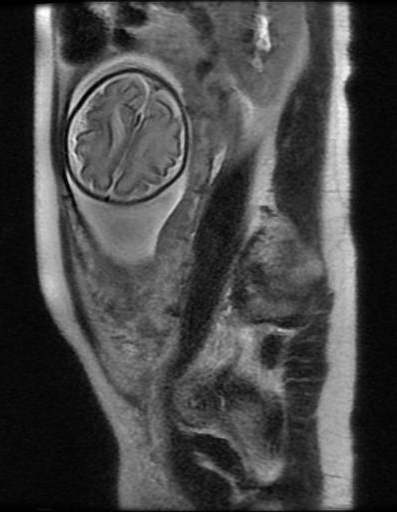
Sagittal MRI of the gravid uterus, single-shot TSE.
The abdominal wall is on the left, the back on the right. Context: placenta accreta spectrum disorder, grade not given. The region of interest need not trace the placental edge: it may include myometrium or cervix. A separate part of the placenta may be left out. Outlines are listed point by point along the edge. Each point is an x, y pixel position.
Region of interest for placenta accreta: outline (195, 116) (206, 122) (211, 162) (194, 225) (178, 328) (165, 360) (147, 376) (139, 376) (115, 367) (85, 314) (65, 194) (100, 256) (138, 266) (153, 261) (158, 236) (187, 191) (194, 162).
The region spans about 50% of the picture's height.